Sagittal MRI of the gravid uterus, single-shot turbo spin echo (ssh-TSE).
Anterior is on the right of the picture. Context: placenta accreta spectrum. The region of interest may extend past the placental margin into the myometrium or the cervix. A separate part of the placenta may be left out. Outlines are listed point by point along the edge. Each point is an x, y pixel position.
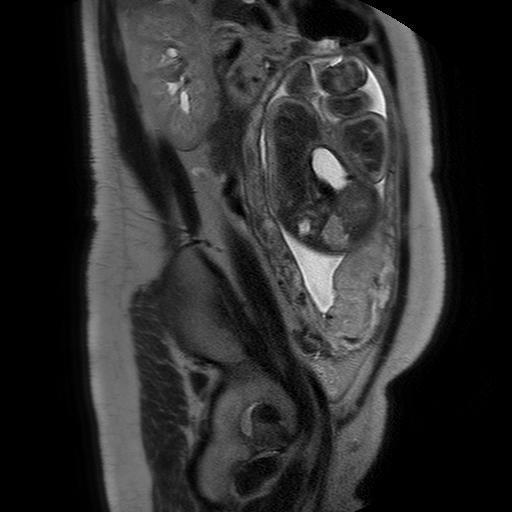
Placental region of interest: outline 387,213 337,269 338,299 326,317 307,302 274,228 265,238 273,275 308,332 331,354 347,354 369,341 389,300 387,280 394,241.
From top to bottom the region covers roughly 30% of the picture.